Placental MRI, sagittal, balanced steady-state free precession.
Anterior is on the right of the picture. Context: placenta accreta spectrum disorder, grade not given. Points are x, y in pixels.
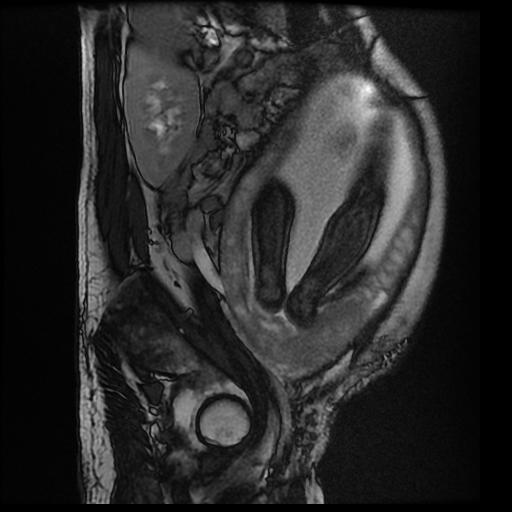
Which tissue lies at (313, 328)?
Placenta.
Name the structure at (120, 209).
Paraspinal muscle.
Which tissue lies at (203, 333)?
Iliopsoas muscle.
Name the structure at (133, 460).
Gluteal muscle.
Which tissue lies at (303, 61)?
Maternal bowel.